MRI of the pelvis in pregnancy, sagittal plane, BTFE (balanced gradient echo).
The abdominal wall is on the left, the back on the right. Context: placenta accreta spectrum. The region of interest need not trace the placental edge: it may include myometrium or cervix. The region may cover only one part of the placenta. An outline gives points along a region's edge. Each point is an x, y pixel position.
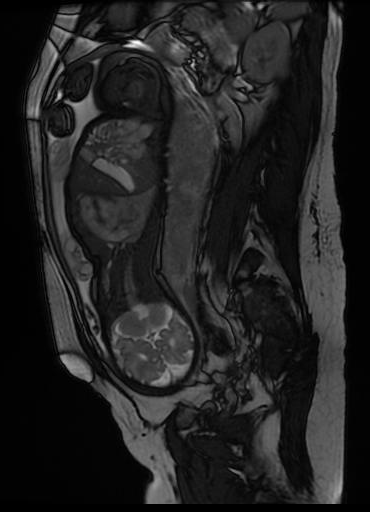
- From top to bottom the placental region of interest covers roughly 60% of the picture.
Placental region of interest: outline 186,65 196,87 209,102 219,153 201,224 199,307 204,327 201,361 198,361 200,340 195,323 163,270 171,136 178,88.